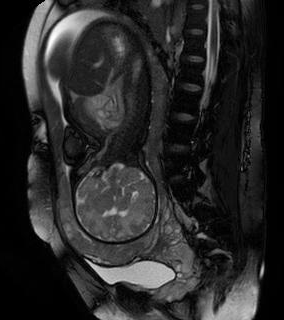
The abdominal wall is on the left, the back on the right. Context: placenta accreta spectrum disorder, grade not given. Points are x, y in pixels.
Sagittal MRI of a pregnant patient, balanced steady-state free precession.
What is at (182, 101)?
Maternal vertebral body.
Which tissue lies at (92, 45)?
Fetal trunk.
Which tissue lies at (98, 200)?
Fetal brain.
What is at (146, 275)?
Maternal bladder.
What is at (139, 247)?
Placenta.